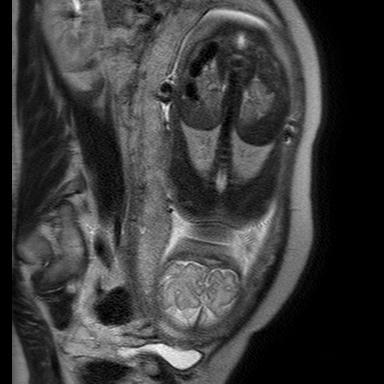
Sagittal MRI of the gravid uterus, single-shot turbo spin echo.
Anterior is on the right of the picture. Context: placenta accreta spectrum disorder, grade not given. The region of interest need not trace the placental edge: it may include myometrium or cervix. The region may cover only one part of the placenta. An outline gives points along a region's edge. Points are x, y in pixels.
Measurements: At its thickest the region of interest for placenta accreta measures about 15% of its long extent. It takes up about 6% of the picture's area.
Region of interest for placenta accreta: outline 193,14 172,15 153,28 138,74 131,112 134,196 127,248 129,291 134,309 153,327 151,285 170,228 168,207 156,169 162,128 153,89 154,83 164,77 173,61 179,42 196,21.